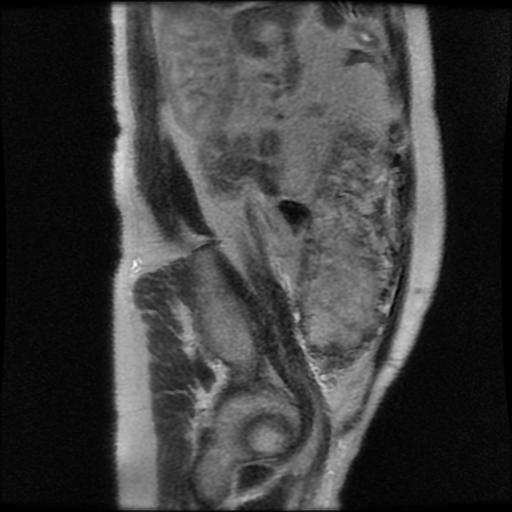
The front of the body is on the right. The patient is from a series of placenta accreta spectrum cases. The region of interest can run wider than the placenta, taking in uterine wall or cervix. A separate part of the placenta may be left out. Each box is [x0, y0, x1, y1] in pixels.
MRI of the pelvis in pregnancy, sagittal plane, single-shot TSE.
At its thickest the region of interest for placenta accreta measures about 50% of its long extent. It fills about 4% of the picture.
Region of interest for placenta accreta: box [300, 181, 390, 364].